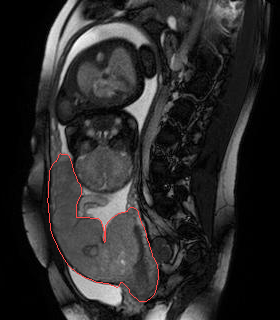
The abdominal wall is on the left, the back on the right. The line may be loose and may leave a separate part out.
Sagittal MRI of the gravid uterus, balanced turbo field echo, with an outline drawn in.
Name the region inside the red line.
The placental region of interest. It takes up about 8% of the picture's area.